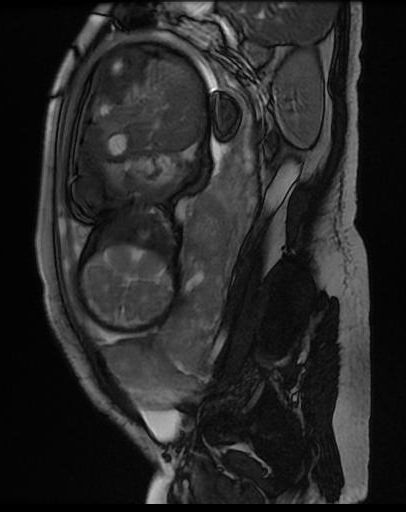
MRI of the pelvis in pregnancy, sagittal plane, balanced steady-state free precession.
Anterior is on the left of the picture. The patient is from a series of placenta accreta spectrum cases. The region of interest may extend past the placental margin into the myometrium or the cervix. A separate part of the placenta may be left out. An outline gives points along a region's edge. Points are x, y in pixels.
{"placenta accreta region of interest": "outline (240, 147) (251, 149) (257, 161) (260, 198) (233, 259) (206, 364) (179, 401) (146, 409) (107, 363) (107, 346) (153, 338) (162, 328) (178, 297) (189, 211)"}
The region takes up about 7% of the picture's area.